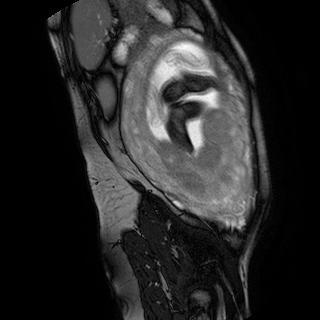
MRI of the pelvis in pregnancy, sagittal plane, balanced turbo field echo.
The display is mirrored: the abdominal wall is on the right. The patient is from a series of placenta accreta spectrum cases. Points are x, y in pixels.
Maternal bowel: (134, 21).
Amniotic fluid: (184, 56).
Placenta: (225, 141) and (190, 180).
Gluteal muscle: (130, 244).
Hip or thigh muscle: (209, 256).